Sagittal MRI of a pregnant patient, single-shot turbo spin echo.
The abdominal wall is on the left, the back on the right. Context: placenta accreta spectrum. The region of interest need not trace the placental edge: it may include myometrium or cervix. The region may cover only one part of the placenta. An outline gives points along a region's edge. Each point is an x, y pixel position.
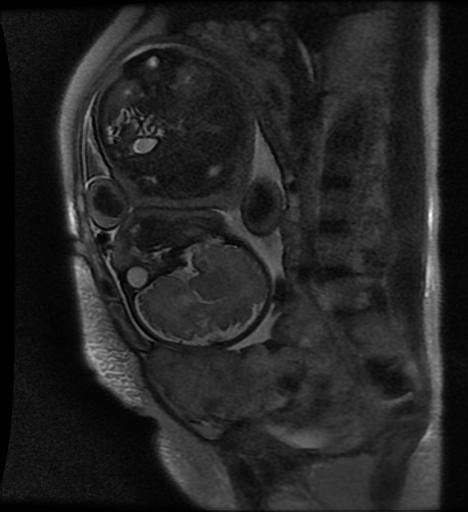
- The placental region of interest takes up about 7% of the picture's area.
- From top to bottom the region covers roughly 30% of the picture.
Position of the placental region of interest: outline (289, 270) (308, 285) (350, 367) (367, 424) (334, 430) (237, 417) (222, 424) (185, 411) (157, 385) (146, 364) (150, 350) (200, 354) (260, 345) (283, 315).